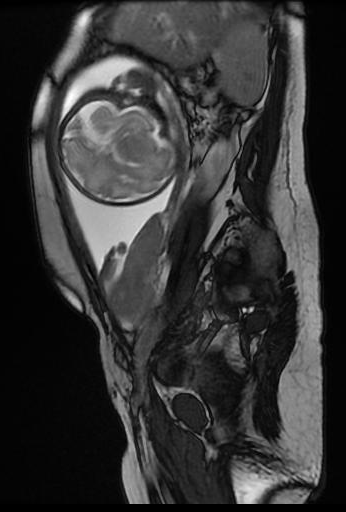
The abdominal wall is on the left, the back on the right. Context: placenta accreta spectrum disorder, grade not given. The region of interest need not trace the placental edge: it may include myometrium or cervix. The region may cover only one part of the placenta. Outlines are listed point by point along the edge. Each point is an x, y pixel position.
Sagittal MRI of the gravid uterus, balanced turbo field echo.
The region of interest for placenta accreta is at most about 35% as thick as it is long.
Region of interest for placenta accreta: outline (158, 213) (171, 216) (152, 304) (138, 325) (124, 328) (106, 301) (122, 277) (132, 242).